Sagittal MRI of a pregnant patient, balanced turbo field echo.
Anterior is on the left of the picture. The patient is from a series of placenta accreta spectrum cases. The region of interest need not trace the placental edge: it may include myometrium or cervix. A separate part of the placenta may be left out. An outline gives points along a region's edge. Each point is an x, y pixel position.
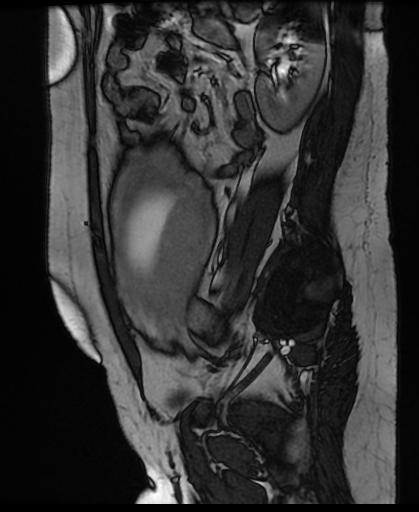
- The placental region of interest fills about 4% of the picture.
- At its thickest the region measures about 35% of its long extent.
Placental region of interest: outline (202, 193) (211, 194) (215, 232) (186, 312) (192, 357) (172, 339) (173, 351) (149, 346) (132, 326) (120, 300) (114, 249) (134, 270) (155, 278) (173, 206).